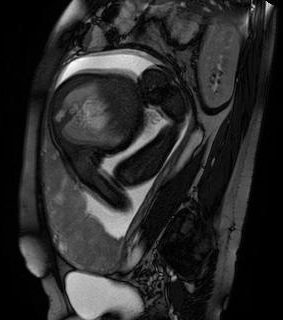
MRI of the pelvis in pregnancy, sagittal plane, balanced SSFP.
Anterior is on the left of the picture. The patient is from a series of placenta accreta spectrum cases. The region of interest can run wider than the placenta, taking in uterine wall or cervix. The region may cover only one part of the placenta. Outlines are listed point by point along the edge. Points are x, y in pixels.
At its thickest the placental region of interest measures about 30% of its long extent.
{"placental region of interest": "outline (47, 132) (61, 170) (82, 198) (81, 212) (94, 218) (104, 233) (115, 238) (124, 236) (122, 262) (115, 272) (81, 270) (67, 262) (53, 243) (41, 167)"}